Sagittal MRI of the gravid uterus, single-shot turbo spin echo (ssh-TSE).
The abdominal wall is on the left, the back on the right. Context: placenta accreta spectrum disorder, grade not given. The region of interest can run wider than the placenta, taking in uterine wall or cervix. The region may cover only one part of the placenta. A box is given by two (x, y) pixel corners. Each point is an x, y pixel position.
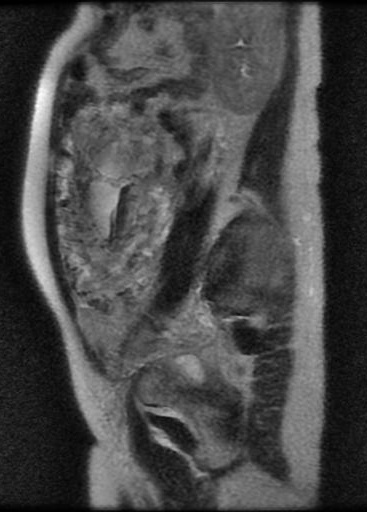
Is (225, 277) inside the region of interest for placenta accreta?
No, it lies outside the region.
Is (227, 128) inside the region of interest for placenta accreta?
No, it is outside.
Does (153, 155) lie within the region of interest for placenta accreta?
Yes, it lies within the region.
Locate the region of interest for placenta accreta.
Region of interest for placenta accreta: box (55, 109)-(180, 309).